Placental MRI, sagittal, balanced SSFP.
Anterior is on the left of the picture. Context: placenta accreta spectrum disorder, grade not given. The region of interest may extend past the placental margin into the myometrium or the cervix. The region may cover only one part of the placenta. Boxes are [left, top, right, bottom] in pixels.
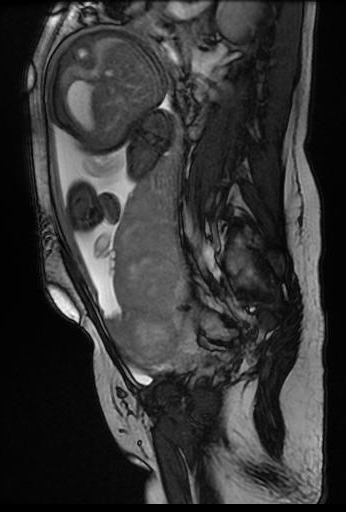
The region of interest for placenta accreta takes up about 7% of the picture's area.
Position of the region of interest for placenta accreta: box [106, 154, 194, 370].